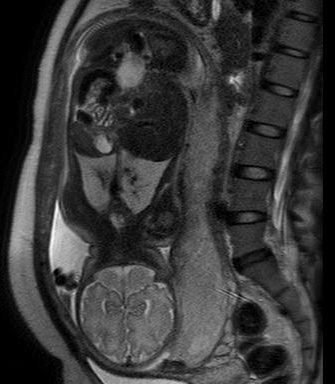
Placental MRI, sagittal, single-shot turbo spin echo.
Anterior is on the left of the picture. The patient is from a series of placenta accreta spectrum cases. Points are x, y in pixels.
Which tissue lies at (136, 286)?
Fetal brain.
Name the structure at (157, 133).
Fetal trunk.
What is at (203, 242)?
Placenta.
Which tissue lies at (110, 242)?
Fetal face or neck.